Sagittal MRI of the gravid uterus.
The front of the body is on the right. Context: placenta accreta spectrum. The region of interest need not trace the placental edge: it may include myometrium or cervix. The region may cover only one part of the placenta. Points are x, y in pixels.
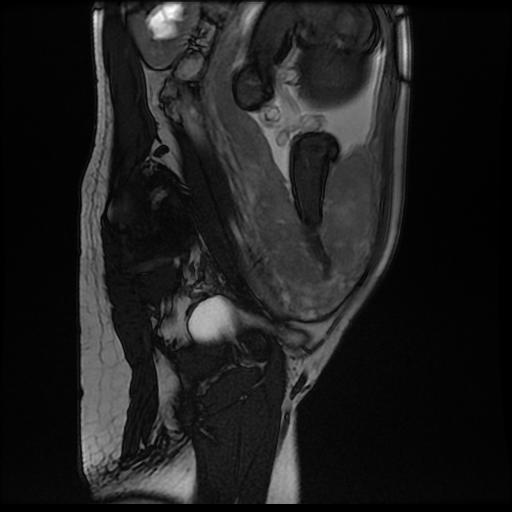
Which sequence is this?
Balanced steady-state free precession.
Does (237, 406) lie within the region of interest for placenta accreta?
No.
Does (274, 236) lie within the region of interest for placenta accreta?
Yes, it lies within the region.
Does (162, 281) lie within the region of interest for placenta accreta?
No, it lies outside the region.